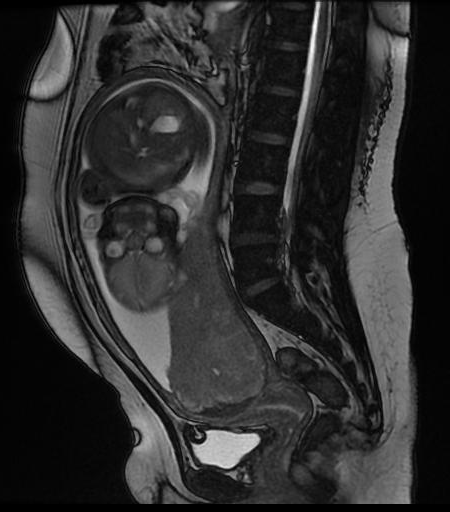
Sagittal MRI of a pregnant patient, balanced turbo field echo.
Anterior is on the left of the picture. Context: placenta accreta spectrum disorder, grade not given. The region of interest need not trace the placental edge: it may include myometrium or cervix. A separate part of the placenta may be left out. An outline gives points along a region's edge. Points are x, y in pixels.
Position of the region of interest for placenta accreta: outline 207,214 216,215 226,275 243,310 276,370 311,404 300,428 208,424 177,406 169,302 190,234.
From top to bottom the region covers roughly 40% of the picture.